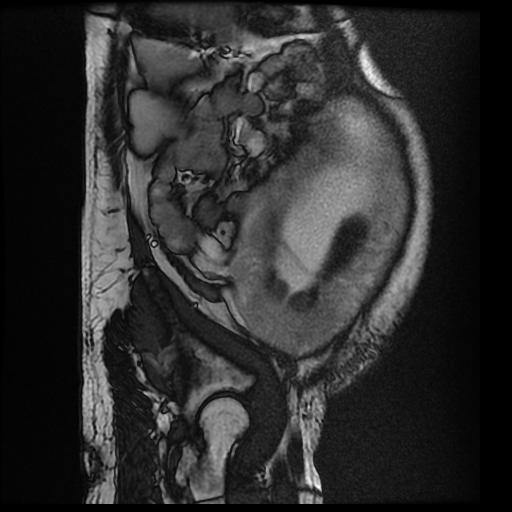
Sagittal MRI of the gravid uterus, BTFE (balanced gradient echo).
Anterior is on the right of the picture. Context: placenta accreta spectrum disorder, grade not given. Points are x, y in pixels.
Maternal bowel: (148, 118) and (163, 214).
Placenta: (321, 315).
Gluteal muscle: (133, 415).